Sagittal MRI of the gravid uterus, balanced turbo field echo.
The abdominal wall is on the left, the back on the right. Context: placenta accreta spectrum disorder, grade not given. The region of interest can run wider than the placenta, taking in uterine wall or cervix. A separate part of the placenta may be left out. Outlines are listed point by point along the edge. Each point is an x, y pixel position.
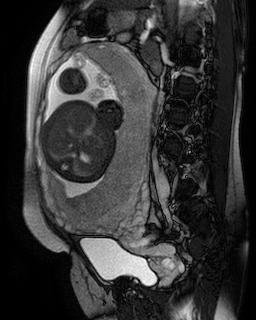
Placenta accreta region of interest: outline 97,42 126,46 157,89 148,153 149,212 135,234 120,239 76,235 63,229 47,215 43,197 43,181 50,174 64,186 67,197 91,194 113,161 125,118 123,100 105,69 78,50 83,44.
- The region takes up about 13% of the picture's area.
- At its thickest the region measures about 30% of its long extent.